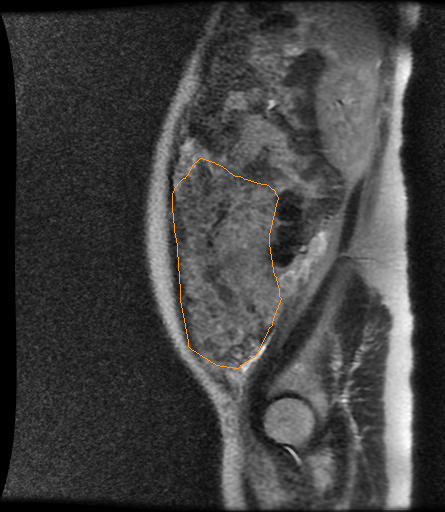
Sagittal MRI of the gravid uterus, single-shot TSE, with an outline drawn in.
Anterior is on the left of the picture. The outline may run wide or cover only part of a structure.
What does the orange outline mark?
The region of interest for placenta accreta. It takes up about 7% of the picture's area.